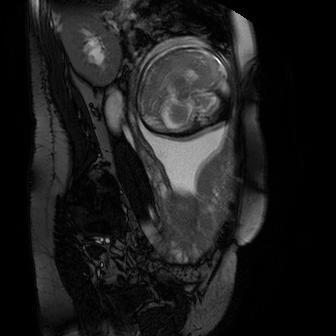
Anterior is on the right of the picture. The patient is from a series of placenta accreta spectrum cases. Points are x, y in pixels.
Sagittal MRI of the gravid uterus, balanced SSFP.
{"fetal brain": "(188, 58)", "subcutaneous fat": "(56, 177)", "iliopsoas muscle": "(139, 196)", "hip bone": "(103, 215)", "gluteal muscle": "(66, 227) and (87, 298)", "placenta": "(186, 238)"}